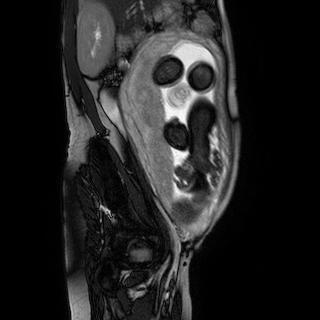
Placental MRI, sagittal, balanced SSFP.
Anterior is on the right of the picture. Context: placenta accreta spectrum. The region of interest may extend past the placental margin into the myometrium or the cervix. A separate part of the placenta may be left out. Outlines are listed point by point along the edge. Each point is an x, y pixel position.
Placental region of interest: outline 167,28 157,29 143,39 122,79 118,101 133,146 170,215 172,158 162,136 160,97 150,77 152,62 181,36 179,31.
- The region takes up about 5% of the picture's area.